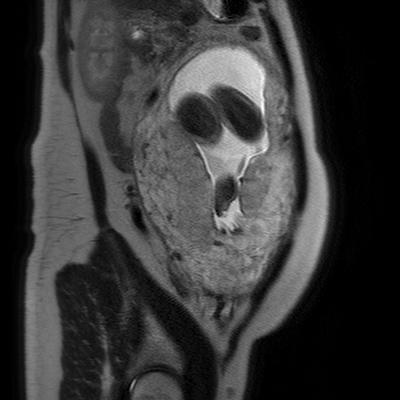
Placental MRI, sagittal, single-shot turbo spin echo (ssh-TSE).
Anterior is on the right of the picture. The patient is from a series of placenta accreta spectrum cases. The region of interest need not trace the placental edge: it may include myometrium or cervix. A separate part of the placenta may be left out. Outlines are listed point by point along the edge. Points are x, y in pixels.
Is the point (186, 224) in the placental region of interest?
Yes, it lies within the region.
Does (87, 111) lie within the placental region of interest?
No.
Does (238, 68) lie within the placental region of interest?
No, it is outside.
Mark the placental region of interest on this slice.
Placental region of interest: outline 149,114 137,119 137,185 164,244 181,272 200,289 249,294 291,227 299,196 294,155 288,146 250,161 241,184 249,221 244,231 227,239 212,229 210,185 201,155 177,124.